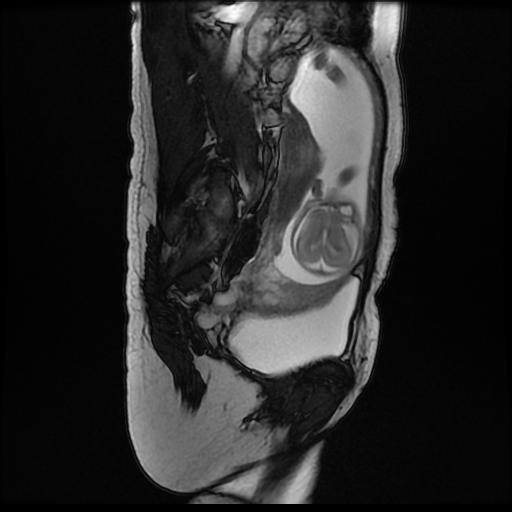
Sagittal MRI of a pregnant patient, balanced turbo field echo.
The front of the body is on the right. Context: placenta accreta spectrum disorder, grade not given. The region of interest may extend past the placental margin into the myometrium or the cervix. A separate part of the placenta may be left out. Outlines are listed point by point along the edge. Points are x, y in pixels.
- At its thickest the region of interest for placenta accreta measures about 45% of its long extent.
Position of the region of interest for placenta accreta: outline 274,227 260,256 244,271 249,305 262,315 282,317 324,306 335,297 344,279 313,284 282,272 275,259.